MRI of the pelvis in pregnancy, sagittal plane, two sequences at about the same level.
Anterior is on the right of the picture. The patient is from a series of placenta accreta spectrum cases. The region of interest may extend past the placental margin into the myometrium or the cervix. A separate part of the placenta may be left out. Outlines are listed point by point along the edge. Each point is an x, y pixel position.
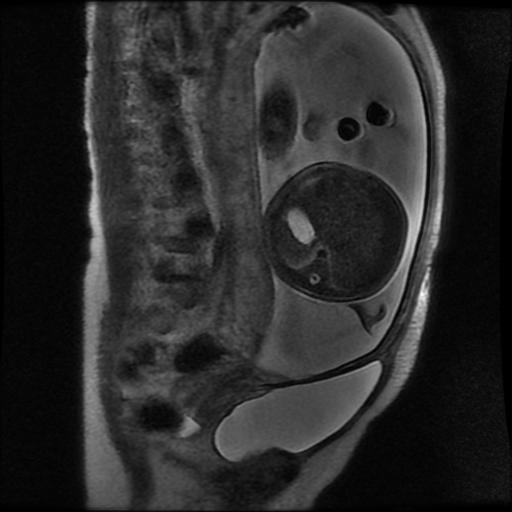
Image 1, single-shot turbo spin echo: placenta accreta region of interest, outline 247,33 225,34 211,75 207,128 228,232 228,274 215,321 226,354 182,378 174,392 184,413 209,425 229,403 279,383 254,365 272,296 253,153 258,39.
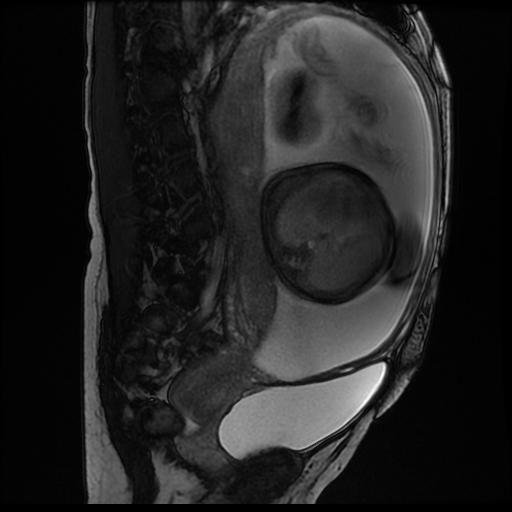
Image 2, balanced steady-state free precession: region of interest, outline 299,6 279,9 256,22 224,71 212,110 212,154 230,240 223,304 226,337 214,352 182,369 171,382 170,402 194,422 207,423 252,383 275,380 247,362 272,312 274,291 257,223 260,81 264,55 275,36 289,24 312,15.